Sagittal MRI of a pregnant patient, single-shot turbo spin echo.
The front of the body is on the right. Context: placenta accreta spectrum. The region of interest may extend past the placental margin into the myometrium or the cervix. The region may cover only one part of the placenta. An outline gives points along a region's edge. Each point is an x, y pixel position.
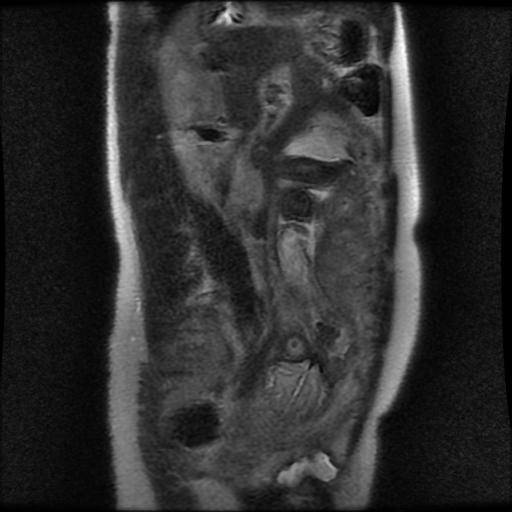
Position of the placental region of interest: outline 369,165 348,182 321,256 324,282 351,314 357,338 357,376 332,413 292,437 262,437 229,402 221,416 226,431 263,463 288,470 298,461 318,455 351,411 368,378 387,237 385,200.
- The region takes up about 5% of the picture's area.
- It is at most about 20% as thick as it is long.